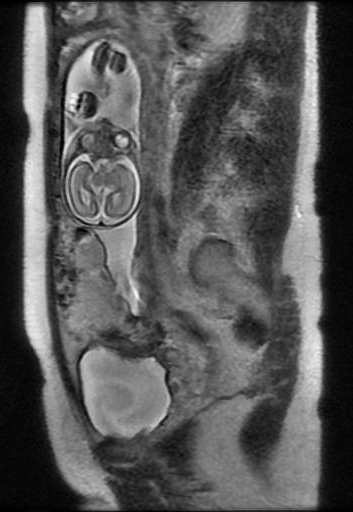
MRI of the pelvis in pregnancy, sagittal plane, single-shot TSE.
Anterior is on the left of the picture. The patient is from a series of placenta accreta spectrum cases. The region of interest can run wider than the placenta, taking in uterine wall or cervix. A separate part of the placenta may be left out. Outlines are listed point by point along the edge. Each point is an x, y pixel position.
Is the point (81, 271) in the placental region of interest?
Yes, it is inside.
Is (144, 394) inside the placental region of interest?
No, it lies outside the region.
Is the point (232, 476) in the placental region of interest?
No, it lies outside the region.
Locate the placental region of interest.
Placental region of interest: outline (150, 123) (159, 136) (156, 227) (164, 306) (204, 345) (211, 360) (192, 386) (170, 383) (168, 368) (153, 357) (145, 362) (122, 362) (96, 352) (81, 353) (72, 346) (53, 276) (50, 247) (56, 212) (97, 237) (109, 278) (128, 310) (139, 313) (144, 308) (131, 267) (139, 235) (143, 138).